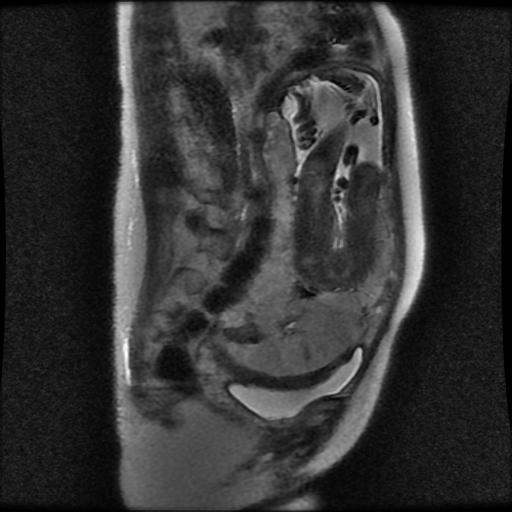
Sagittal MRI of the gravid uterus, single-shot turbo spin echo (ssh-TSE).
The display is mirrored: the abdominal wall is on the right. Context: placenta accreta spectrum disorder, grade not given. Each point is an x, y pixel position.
Position of the maternal bowel: (331, 29).
Position of the iliopsoas muscle: (208, 97).
Position of the fetal limb: (360, 245).
Position of the rectum or sigmoid colon: (194, 323).
Position of the cervix: (226, 362).
Position of the gluteal muscle: (148, 437) and (196, 457).